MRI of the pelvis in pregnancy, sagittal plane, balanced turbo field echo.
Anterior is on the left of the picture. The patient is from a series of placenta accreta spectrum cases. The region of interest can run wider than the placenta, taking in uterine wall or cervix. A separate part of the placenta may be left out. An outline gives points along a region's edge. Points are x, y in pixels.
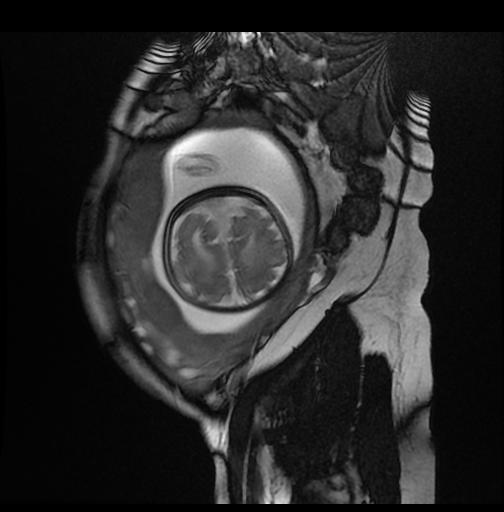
The placental region of interest spans about 45% of the picture's height. It is at most about 25% as thick as it is long.
Placental region of interest: outline 152,154 161,157 162,194 159,219 147,251 150,270 191,324 234,333 213,364 193,382 172,373 138,345 115,303 108,262 108,210 118,175 132,156.